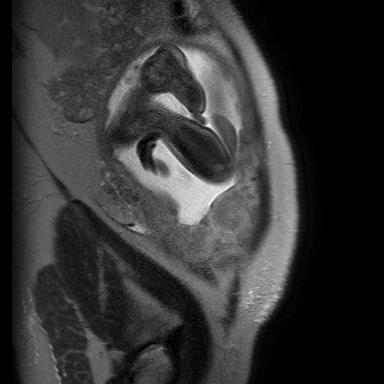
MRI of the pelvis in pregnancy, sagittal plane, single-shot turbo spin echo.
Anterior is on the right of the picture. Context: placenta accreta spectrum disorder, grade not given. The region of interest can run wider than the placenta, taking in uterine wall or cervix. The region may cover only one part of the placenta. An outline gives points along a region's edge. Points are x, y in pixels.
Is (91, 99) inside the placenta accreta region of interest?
No.
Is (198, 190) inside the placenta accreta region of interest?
No.
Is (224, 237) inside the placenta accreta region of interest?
Yes, it is inside.
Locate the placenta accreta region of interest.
Placenta accreta region of interest: outline 243,180 221,195 205,221 194,226 177,221 175,201 166,194 142,189 142,212 149,230 182,263 224,268 242,262 256,235 260,206 255,182.